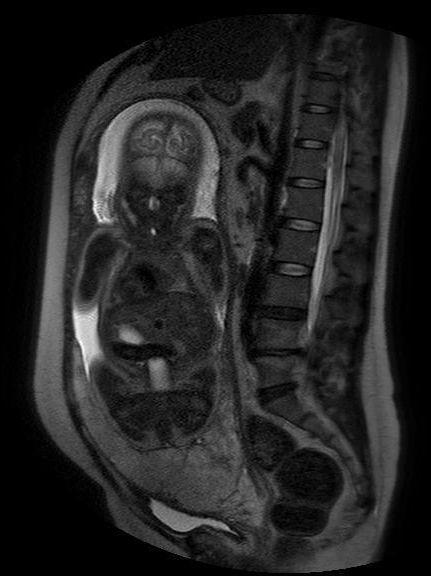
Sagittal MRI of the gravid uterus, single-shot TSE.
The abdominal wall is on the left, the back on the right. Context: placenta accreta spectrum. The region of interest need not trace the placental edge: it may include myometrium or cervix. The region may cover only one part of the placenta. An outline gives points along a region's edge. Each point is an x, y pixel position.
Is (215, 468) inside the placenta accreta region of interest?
Yes, it is inside.
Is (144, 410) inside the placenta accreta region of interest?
No, it is outside.
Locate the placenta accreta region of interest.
Placenta accreta region of interest: outline 229,336 237,422 247,464 265,492 263,510 252,524 194,516 139,489 116,471 82,426 75,402 75,343 91,399 131,446 150,451 198,443 219,406.